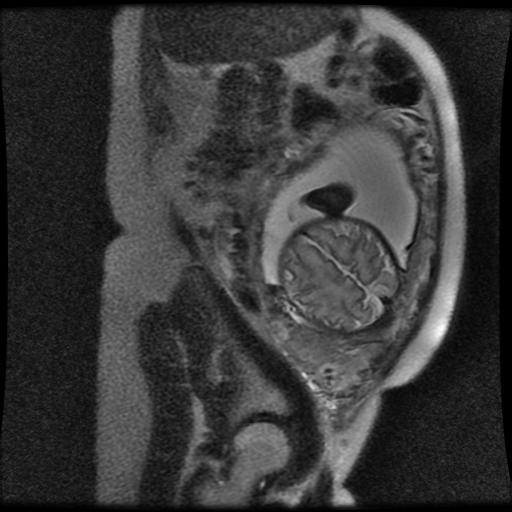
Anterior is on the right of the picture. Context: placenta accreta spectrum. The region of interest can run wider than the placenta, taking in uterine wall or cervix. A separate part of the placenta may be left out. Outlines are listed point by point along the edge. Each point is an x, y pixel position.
MRI of the pelvis in pregnancy, sagittal plane, single-shot TSE.
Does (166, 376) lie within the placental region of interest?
No, it lies outside the region.
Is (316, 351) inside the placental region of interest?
Yes, it lies within the region.
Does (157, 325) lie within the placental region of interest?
No.
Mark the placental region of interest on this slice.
Placental region of interest: outline (419, 245) (391, 315) (366, 334) (332, 335) (287, 315) (278, 314) (274, 319) (296, 360) (318, 386) (340, 393) (348, 386) (360, 386) (382, 366) (417, 282).